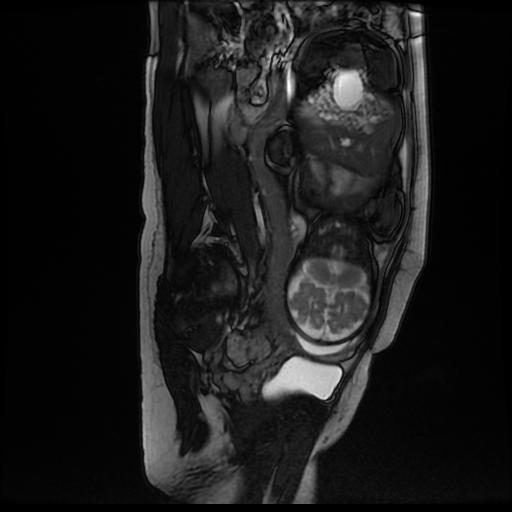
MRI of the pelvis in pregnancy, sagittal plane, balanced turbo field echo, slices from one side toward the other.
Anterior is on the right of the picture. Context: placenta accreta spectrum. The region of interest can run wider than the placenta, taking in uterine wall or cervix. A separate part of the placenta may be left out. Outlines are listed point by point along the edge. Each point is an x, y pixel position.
Image 1: region of interest for placenta accreta, outline (281, 69) (273, 76) (273, 100) (249, 132) (246, 150) (269, 231) (263, 290) (270, 325) (271, 345) (278, 356) (301, 353) (287, 327) (282, 301) (283, 268) (290, 251) (288, 213) (284, 193) (261, 161) (260, 151) (265, 134) (283, 112) (285, 83).
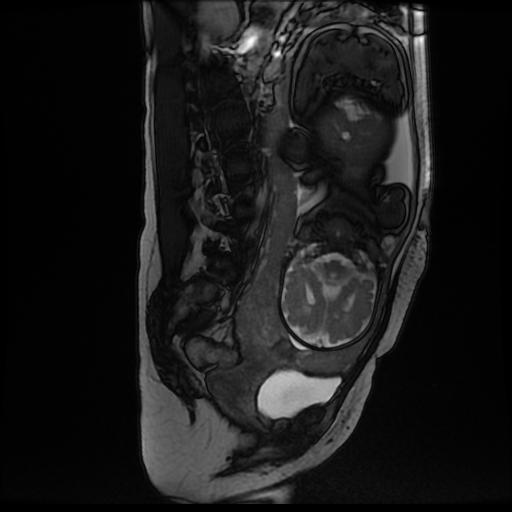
Image 2: region of interest, outline (281, 108) (270, 111) (267, 121) (270, 190) (260, 249) (251, 280) (239, 294) (233, 314) (239, 360) (208, 377) (211, 397) (225, 419) (240, 419) (260, 383) (280, 367) (318, 376) (351, 367) (376, 326) (357, 343) (336, 353) (295, 352) (281, 327) (274, 287) (294, 216) (294, 182) (276, 154) (277, 136) (286, 121).
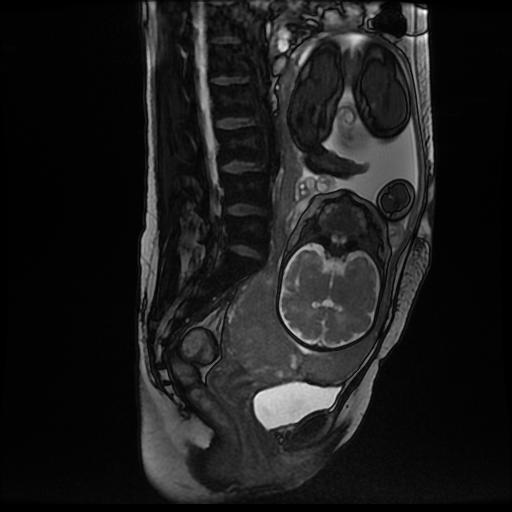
Image 3: region of interest, outline (291, 60) (279, 76) (277, 90) (281, 161) (271, 197) (273, 241) (269, 259) (242, 282) (235, 293) (223, 325) (221, 358) (207, 375) (207, 381) (229, 402) (244, 402) (264, 386) (290, 380) (316, 385) (341, 384) (371, 349) (389, 310) (389, 304) (382, 307) (377, 325) (360, 342) (325, 355) (297, 352) (275, 319) (272, 290) (292, 189) (300, 169) (299, 154) (286, 123) (286, 93) (294, 66).
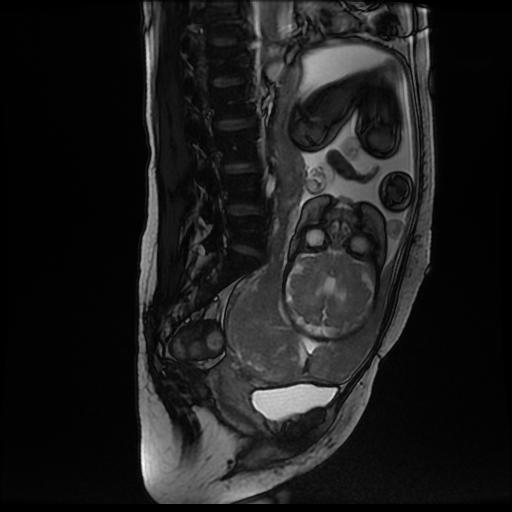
Image 4: region of interest, outline (300, 63) (285, 70) (268, 121) (267, 147) (276, 178) (270, 256) (264, 267) (233, 290) (223, 317) (225, 357) (209, 378) (215, 393) (224, 400) (237, 399) (257, 387) (301, 380) (339, 384) (352, 376) (375, 344) (393, 279) (394, 265) (386, 270) (377, 311) (365, 328) (329, 347) (319, 346) (309, 353) (296, 330) (281, 319) (276, 303) (283, 239) (302, 183) (297, 149) (284, 129) (298, 88).
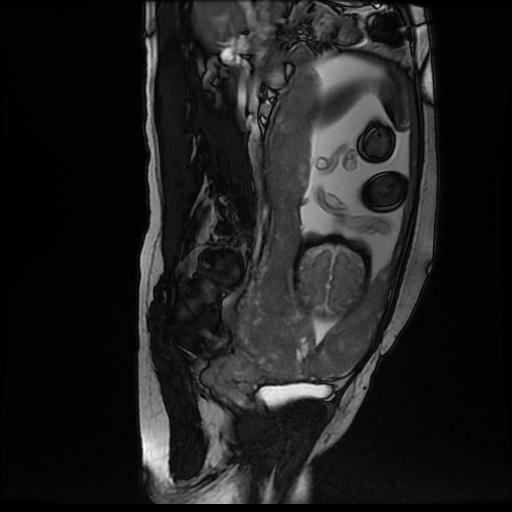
Image 5: region of interest, outline (306, 66) (288, 82) (268, 121) (262, 165) (271, 218) (261, 258) (237, 309) (235, 349) (211, 360) (201, 373) (203, 382) (213, 388) (251, 393) (260, 384) (344, 376) (372, 343) (387, 308) (394, 272) (390, 267) (351, 315) (316, 348) (308, 322) (294, 300) (289, 276) (299, 238) (294, 215) (307, 183) (309, 127) (317, 95) (315, 74).
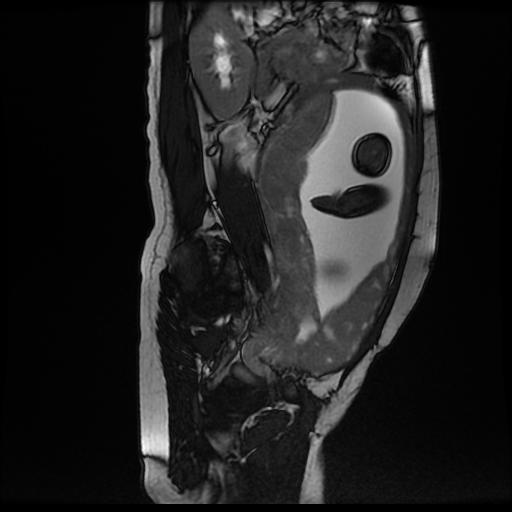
Image 6: region of interest, outline (313, 83) (289, 94) (258, 175) (281, 298) (271, 316) (244, 341) (243, 357) (254, 374) (268, 378) (276, 373) (267, 362) (318, 376) (343, 367) (371, 332) (397, 262) (397, 243) (358, 285) (350, 301) (320, 325) (312, 299) (314, 258) (294, 189) (305, 176) (305, 154) (329, 114) (331, 93).
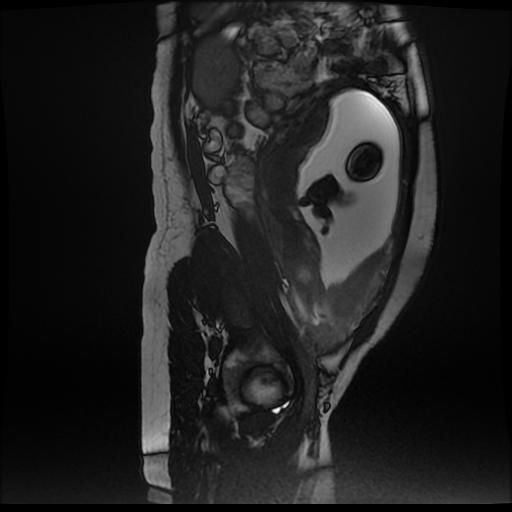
Image 7: region of interest, outline (316, 90) (288, 100) (273, 117) (259, 158) (257, 196) (307, 347) (321, 353) (341, 342) (371, 307) (390, 278) (397, 248) (392, 234) (340, 285) (330, 292) (322, 287) (315, 239) (291, 198) (296, 167) (326, 124) (326, 97).
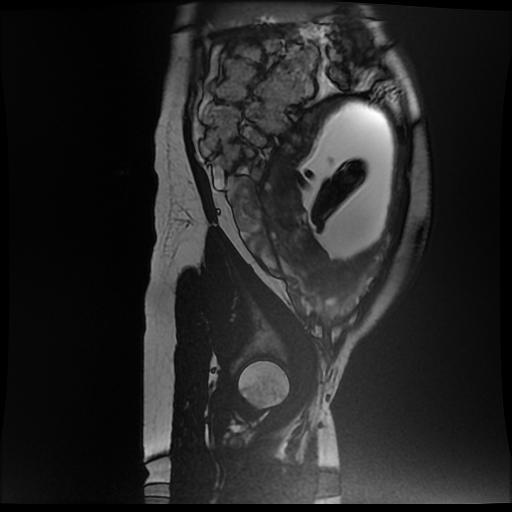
Image 8: region of interest, outline (335, 97) (320, 103) (280, 139) (263, 187) (264, 214) (289, 294) (299, 313) (319, 325) (333, 324) (352, 312) (387, 253) (389, 235) (389, 227) (366, 252) (330, 260) (307, 223) (293, 179) (294, 167) (337, 106).